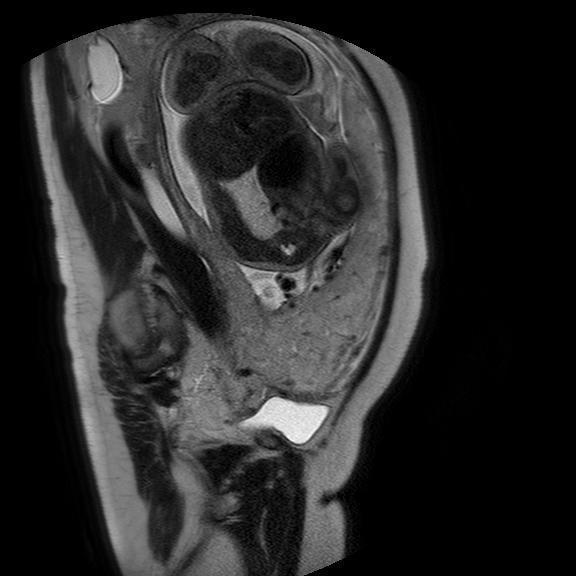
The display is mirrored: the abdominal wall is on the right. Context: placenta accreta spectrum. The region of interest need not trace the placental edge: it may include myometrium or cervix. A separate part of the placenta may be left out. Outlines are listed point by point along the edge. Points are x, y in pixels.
MRI of the pelvis in pregnancy, sagittal plane, single-shot turbo spin echo.
- The placenta accreta region of interest fills about 7% of the picture.
- It spans about 55% of the picture's height.
Position of the placenta accreta region of interest: outline 350,74 345,79 345,133 367,190 352,251 330,284 288,309 263,312 241,271 208,229 190,224 201,255 221,286 240,376 270,393 303,400 330,396 355,375 376,334 389,277 392,209 386,151 374,109 361,83.